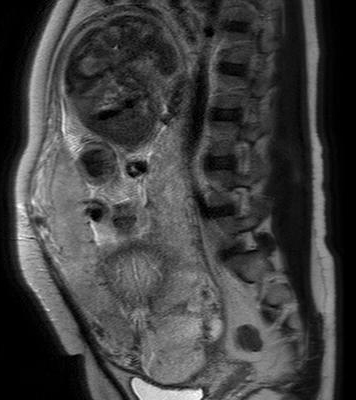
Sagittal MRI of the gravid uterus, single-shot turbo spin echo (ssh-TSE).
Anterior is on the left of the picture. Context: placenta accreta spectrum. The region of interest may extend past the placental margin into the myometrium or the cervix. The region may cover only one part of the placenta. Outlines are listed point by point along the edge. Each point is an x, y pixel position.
The placental region of interest takes up about 16% of the picture's area.
Position of the placental region of interest: outline 177,120 185,124 197,235 220,293 226,325 199,375 183,384 160,386 105,358 45,248 32,211 31,179 38,158 62,138 85,188 82,212 99,275 121,321 137,338 149,328 156,303 169,285 169,267 154,226 150,178 157,136.